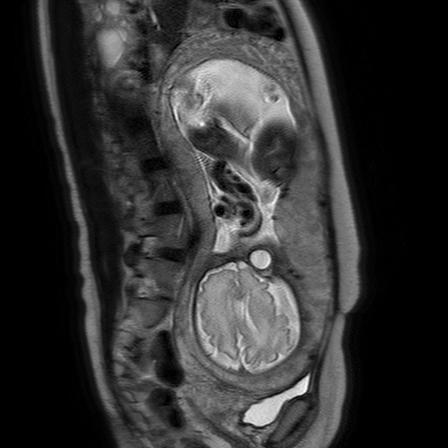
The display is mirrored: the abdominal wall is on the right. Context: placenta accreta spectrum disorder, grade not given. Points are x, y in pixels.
MRI of the pelvis in pregnancy, sagittal plane, single-shot turbo spin echo (ssh-TSE).
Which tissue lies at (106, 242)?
Paraspinal muscle.
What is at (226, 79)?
Amniotic fluid.
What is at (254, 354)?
Fetal brain.
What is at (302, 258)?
Placenta.